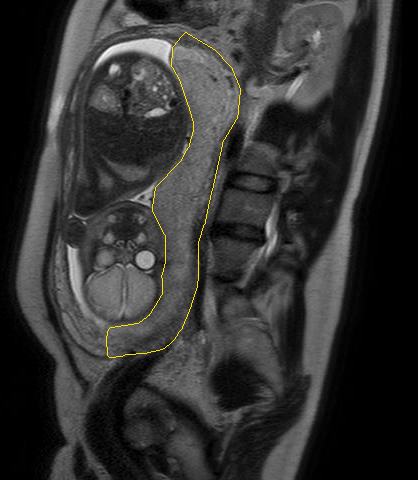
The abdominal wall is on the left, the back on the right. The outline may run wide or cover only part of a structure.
MRI of the pelvis in pregnancy, sagittal plane, single-shot turbo spin echo, with an outline drawn in.
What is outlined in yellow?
The placenta accreta region of interest. It spans about 65% of the picture's height. At its thickest the region measures about 15% of its long extent.